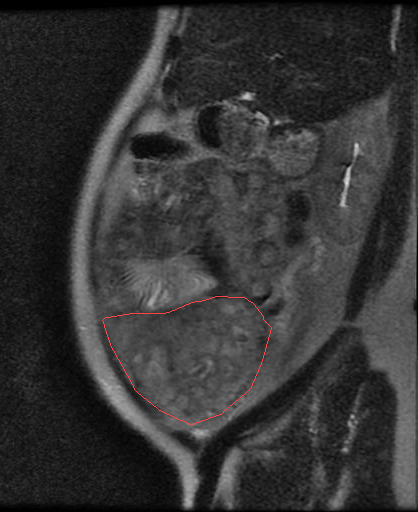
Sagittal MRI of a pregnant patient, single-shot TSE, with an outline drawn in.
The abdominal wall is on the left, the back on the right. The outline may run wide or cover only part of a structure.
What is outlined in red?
The region of interest for placenta accreta. From top to bottom the region covers roughly 25% of the picture. At its thickest the region measures about 65% of its long extent.